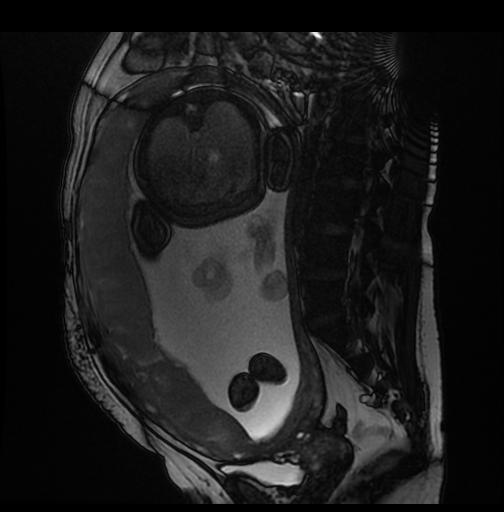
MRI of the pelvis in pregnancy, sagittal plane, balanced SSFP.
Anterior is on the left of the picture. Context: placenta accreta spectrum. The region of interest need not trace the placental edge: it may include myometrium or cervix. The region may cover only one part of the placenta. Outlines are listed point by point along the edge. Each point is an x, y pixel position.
Region of interest for placenta accreta: outline 112,111 136,116 124,165 122,215 156,341 214,410 228,414 260,443 278,448 244,464 216,460 186,446 145,411 86,293 75,237 77,200 98,118.
- From top to bottom the region covers roughly 70% of the picture.